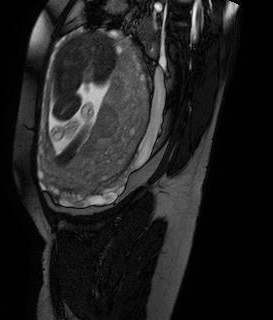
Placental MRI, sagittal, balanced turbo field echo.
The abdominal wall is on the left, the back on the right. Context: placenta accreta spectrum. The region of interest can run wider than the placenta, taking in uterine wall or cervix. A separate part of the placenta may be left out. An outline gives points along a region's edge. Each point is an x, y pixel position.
Position of the placental region of interest: outline 130,34 140,48 152,83 146,127 132,158 115,180 89,195 44,184 46,139 59,166 79,152 97,119.
Measurements: The region is at most about 30% as thick as it is long. It spans about 50% of the picture's height.